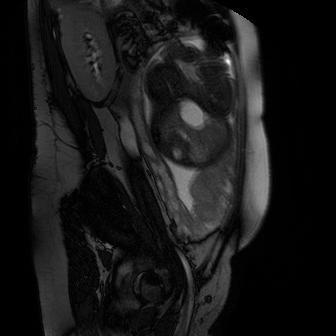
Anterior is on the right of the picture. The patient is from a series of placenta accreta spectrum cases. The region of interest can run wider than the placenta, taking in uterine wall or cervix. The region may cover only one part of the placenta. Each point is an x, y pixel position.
MRI of the pelvis in pregnancy, sagittal plane, balanced turbo field echo.
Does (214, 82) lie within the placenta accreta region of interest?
No.
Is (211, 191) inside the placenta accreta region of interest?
Yes, it lies within the region.
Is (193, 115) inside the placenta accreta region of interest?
No, it lies outside the region.